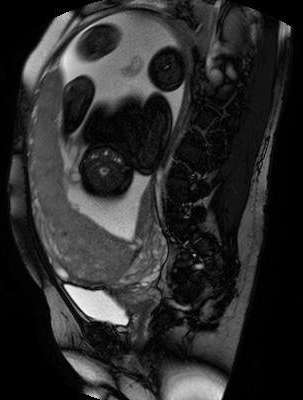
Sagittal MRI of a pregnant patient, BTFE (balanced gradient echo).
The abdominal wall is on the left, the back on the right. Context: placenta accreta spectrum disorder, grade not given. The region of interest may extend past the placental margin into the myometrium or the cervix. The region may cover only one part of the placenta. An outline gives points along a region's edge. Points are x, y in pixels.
Position of the region of interest for placenta accreta: outline 56,58 59,94 55,137 63,196 74,212 113,236 132,243 141,207 153,186 167,249 158,279 154,286 144,291 97,288 62,279 50,265 38,239 26,146 35,82.
The region fills about 10% of the picture. From top to bottom the region covers roughly 60% of the picture.